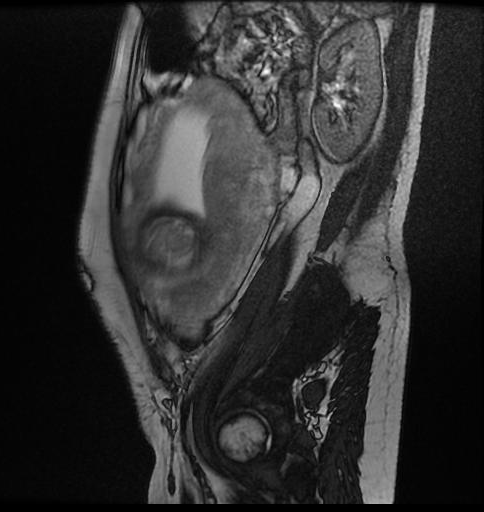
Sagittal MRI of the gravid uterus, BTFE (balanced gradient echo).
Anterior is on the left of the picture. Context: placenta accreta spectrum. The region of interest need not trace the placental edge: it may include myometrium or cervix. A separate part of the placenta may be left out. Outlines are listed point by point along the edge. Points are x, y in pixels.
Position of the placenta accreta region of interest: outline 233,148 266,150 278,177 274,204 245,275 196,344 156,321 148,292 190,281 215,259 204,166.
- The region spans about 40% of the picture's height.